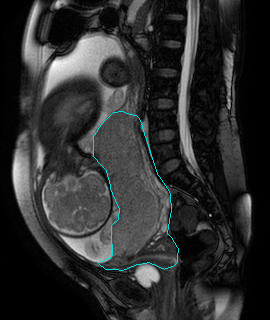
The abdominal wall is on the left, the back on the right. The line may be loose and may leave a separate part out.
MRI of the pelvis in pregnancy, sagittal plane, balanced steady-state free precession, with an outline drawn in.
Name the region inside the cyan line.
The placenta accreta region of interest. It spans about 50% of the picture's height.